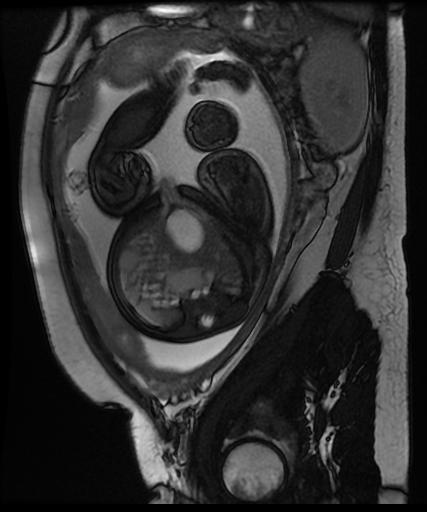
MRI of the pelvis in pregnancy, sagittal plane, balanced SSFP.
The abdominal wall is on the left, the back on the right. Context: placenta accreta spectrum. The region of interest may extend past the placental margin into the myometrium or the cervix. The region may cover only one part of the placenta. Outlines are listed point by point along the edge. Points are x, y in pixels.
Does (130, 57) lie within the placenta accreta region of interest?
Yes, it is inside.
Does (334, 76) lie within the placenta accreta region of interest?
No, it lies outside the region.
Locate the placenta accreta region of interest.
Placenta accreta region of interest: outline 180,25 215,32 221,36 219,47 202,52 177,47 135,83 120,85 107,77 99,77 93,87 86,123 64,152 60,168 62,197 82,239 98,285 118,318 134,333 146,365 179,382 160,395 138,385 118,370 85,310 60,230 49,154 54,112 62,92 80,77 109,41 133,28.